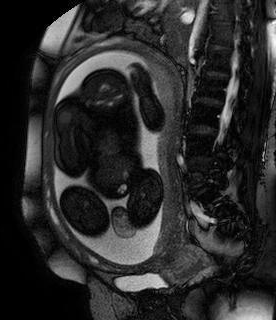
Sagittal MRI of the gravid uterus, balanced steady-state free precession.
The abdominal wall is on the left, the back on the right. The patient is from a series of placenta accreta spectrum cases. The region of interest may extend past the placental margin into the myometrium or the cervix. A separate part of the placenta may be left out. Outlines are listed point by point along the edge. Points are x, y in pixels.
- The region of interest for placenta accreta is at most about 20% as thick as it is long.
Region of interest for placenta accreta: outline 148,46 163,53 181,78 181,130 176,158 184,212 183,229 186,239 201,249 209,260 207,270 194,278 183,280 168,280 159,272 154,260 164,218 159,145 166,125 166,109 156,76 144,57.